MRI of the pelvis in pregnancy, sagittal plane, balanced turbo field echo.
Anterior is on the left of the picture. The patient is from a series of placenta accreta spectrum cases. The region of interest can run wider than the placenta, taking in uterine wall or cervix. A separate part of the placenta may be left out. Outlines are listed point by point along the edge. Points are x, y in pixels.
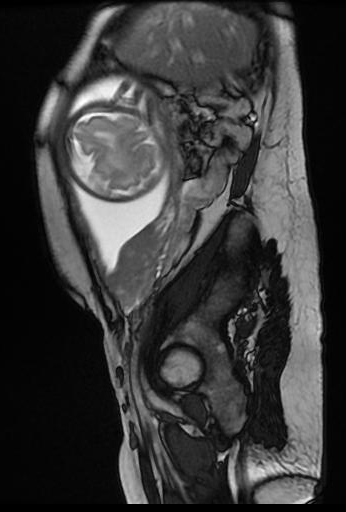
Position of the placental region of interest: outline 175,209 172,232 153,287 143,301 128,312 103,280 116,272 124,245.
The region takes up about 2% of the picture's area.